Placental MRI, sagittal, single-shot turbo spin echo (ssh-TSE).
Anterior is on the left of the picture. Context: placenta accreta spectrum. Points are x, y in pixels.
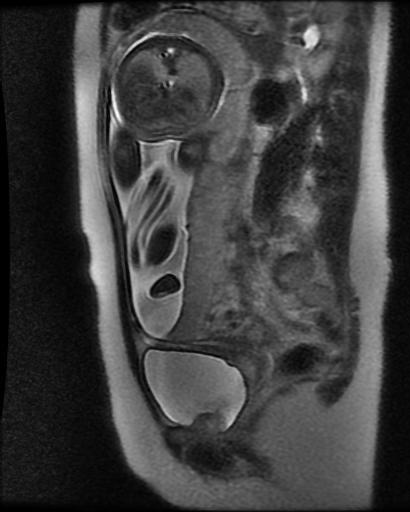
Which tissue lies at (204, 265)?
Placenta.
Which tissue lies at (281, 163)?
Iliopsoas muscle.
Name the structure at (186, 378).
Maternal bladder.
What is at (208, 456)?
Pubic bone.
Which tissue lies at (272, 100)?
Maternal bowel.